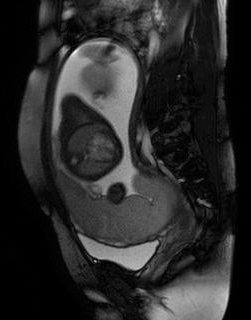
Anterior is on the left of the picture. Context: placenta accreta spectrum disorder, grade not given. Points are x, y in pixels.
Sagittal MRI of the gravid uterus, balanced steady-state free precession.
Amniotic fluid: (75, 62) and (109, 107).
Subcutaneous fat: (33, 129).
Fetal brain: (78, 144) and (101, 167).
Placenta: (89, 210) and (134, 213).
Pubic bone: (117, 284).